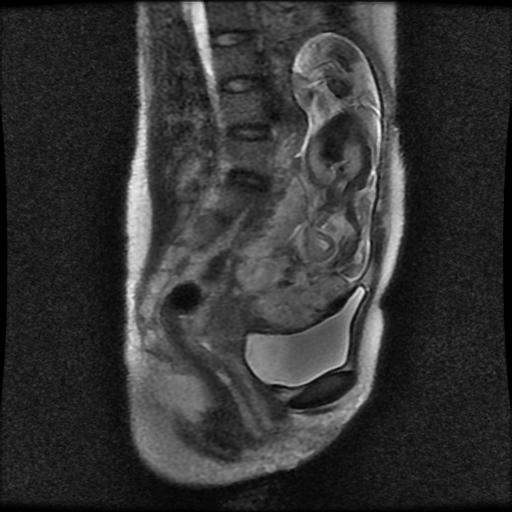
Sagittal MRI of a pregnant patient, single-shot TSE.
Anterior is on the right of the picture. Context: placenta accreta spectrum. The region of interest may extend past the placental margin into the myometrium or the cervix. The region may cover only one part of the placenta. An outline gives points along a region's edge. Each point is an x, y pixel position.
The placental region of interest takes up about 5% of the picture's area.
Position of the placental region of interest: outline 288,169 230,243 221,274 190,321 198,342 234,351 252,330 287,332 309,324 351,291 347,280 329,270 305,266 293,247 293,233 305,221 307,191.